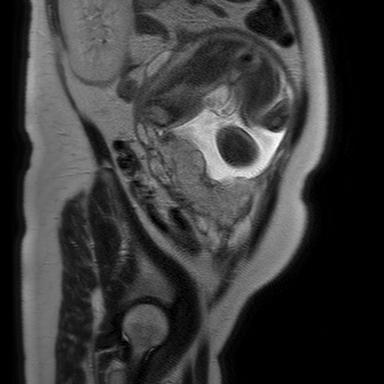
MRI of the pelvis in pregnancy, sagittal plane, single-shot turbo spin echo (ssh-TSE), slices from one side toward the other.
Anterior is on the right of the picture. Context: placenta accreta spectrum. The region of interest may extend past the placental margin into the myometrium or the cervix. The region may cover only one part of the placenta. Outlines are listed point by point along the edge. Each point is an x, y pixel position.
Image 1: region of interest for placenta accreta, outline 172,133 149,144 150,161 163,185 206,231 214,245 239,244 257,215 266,185 264,174 220,181 210,179 199,153.
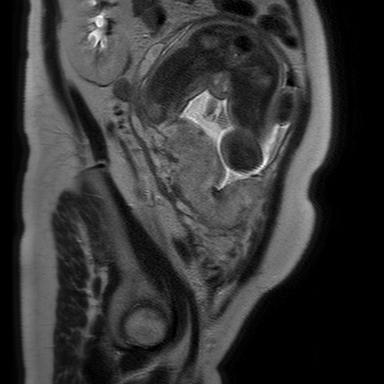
Image 2: region of interest, outline 186,120 150,128 141,137 193,241 199,265 211,280 222,282 244,265 261,228 274,168 216,191 221,169 216,151 208,134.
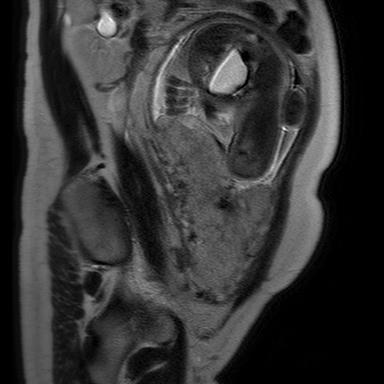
Image 3: region of interest, outline 169,117 141,134 181,230 194,294 217,302 229,297 262,253 273,221 275,185 240,192 214,138.
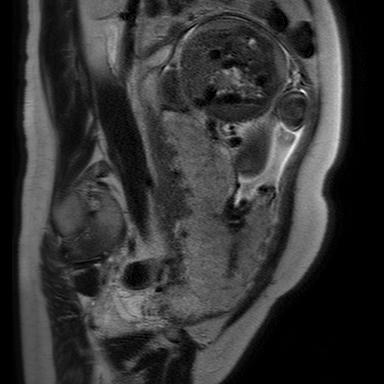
Image 4: region of interest, outline 175,111 145,113 153,167 159,172 157,206 174,259 168,279 150,298 156,311 191,325 232,310 254,282 272,251 281,189 275,198 258,199 246,216 228,219 226,204 234,180 230,153 209,137 200,122.
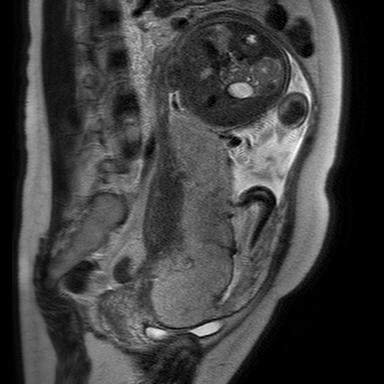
Image 5: region of interest, outline 172,112 157,114 158,155 144,220 143,272 137,282 102,298 102,319 123,334 149,324 190,326 226,310 217,300 233,272 227,158 216,134.
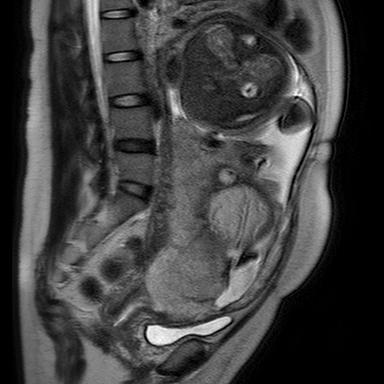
Image 6: region of interest, outline 168,114 145,262 111,290 102,306 101,320 114,335 131,335 142,320 180,323 219,309 214,295 224,286 224,260 201,224 200,212 214,185 214,161 233,150 229,140 205,150 191,128.
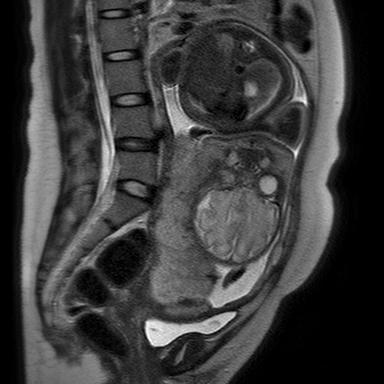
Image 7: region of interest, outline 182,137 163,149 165,165 151,204 148,266 112,311 124,329 133,330 151,316 203,315 213,306 207,300 215,287 215,269 194,244 187,221 195,143.
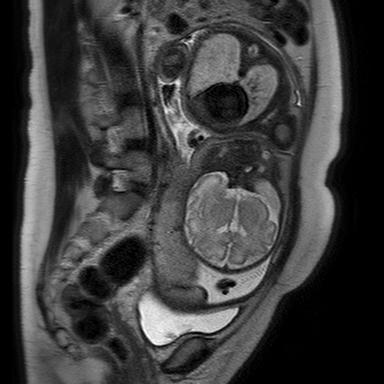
Image 8: region of interest, outline 173,150 168,153 152,215 154,287 165,306 195,310 207,303 203,290 190,287 197,276 197,266 179,239 184,168.